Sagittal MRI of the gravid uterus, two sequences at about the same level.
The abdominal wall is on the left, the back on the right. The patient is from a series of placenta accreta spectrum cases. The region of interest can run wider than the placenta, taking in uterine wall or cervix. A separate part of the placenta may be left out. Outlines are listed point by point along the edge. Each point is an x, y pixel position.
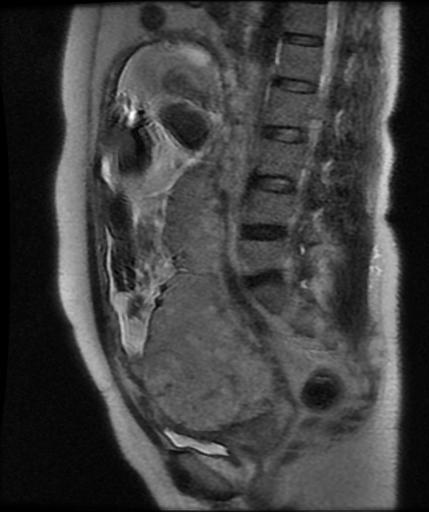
Image 1, single-shot turbo spin echo: placenta accreta region of interest, outline 207,162 218,162 220,261 229,297 269,358 289,410 264,453 170,428 129,371 128,362 146,349 156,301 179,271 167,241 167,200 181,170.
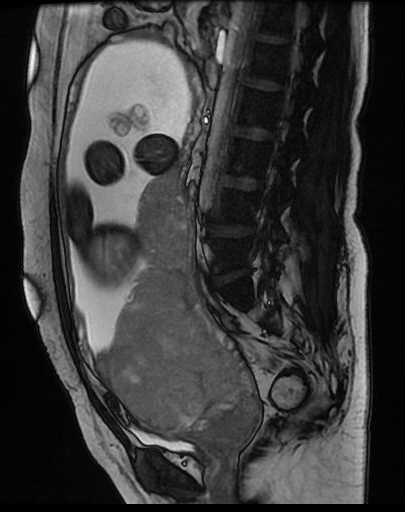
Image 2, balanced turbo field echo: region of interest, outline 190,155 194,263 204,300 240,347 261,408 254,437 236,447 167,440 144,430 96,375 96,359 111,346 119,312 147,268 139,242 142,194.